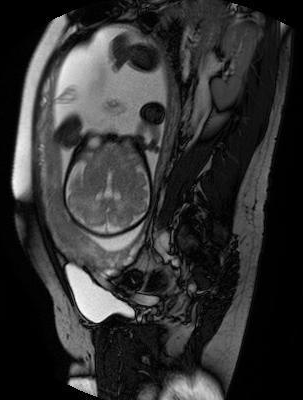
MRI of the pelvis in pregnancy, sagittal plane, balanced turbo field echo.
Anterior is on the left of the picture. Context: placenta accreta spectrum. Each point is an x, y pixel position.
Amniotic fluid: (78, 71) and (139, 88).
Maternal kidney: (224, 90).
Placenta: (44, 127).
Fetal brain: (129, 182).
Iliopsoas muscle: (221, 184).
Gluteal muscle: (213, 307).